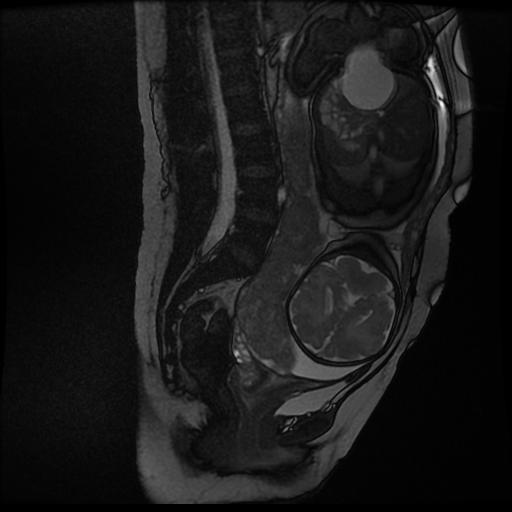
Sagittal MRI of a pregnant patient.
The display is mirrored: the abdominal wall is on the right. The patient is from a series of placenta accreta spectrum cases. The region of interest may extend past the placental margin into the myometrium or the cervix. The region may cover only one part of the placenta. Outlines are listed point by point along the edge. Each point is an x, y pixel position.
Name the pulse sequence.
Balanced turbo field echo.
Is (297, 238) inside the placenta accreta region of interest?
Yes.
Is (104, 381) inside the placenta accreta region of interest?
No.
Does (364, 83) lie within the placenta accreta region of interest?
No, it lies outside the region.
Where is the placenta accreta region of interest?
Placenta accreta region of interest: outline (279, 79) (275, 123) (286, 203) (260, 266) (241, 286) (230, 337) (236, 363) (225, 379) (234, 392) (250, 402) (324, 383) (299, 380) (289, 372) (294, 360) (281, 303) (300, 268) (327, 236) (317, 225) (309, 186) (305, 116).